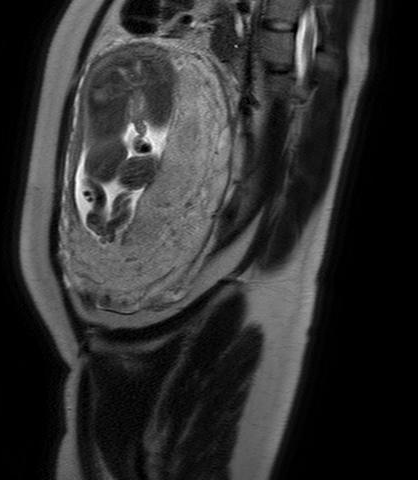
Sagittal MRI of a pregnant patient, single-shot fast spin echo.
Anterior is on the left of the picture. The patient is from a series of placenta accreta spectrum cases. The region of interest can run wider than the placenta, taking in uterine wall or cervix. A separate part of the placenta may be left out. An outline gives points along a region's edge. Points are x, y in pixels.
At its thickest the region of interest for placenta accreta measures about 30% of its long extent. It spans about 55% of the picture's height.
Region of interest for placenta accreta: outline (182, 49) (211, 62) (221, 77) (232, 134) (224, 197) (180, 299) (137, 312) (103, 310) (67, 276) (67, 265) (103, 258) (125, 240) (176, 117).